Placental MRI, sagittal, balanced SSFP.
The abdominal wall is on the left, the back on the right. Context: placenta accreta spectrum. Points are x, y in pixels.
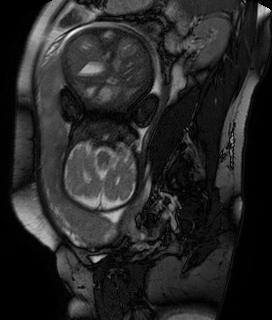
Position of the fetal trunk: (77, 57) and (113, 117).
Position of the fetal limb: (70, 99).
Position of the placenta: (47, 121) and (52, 179).
Position of the fetal brain: (75, 183) and (115, 187).
Position of the gluteal muscle: (208, 274).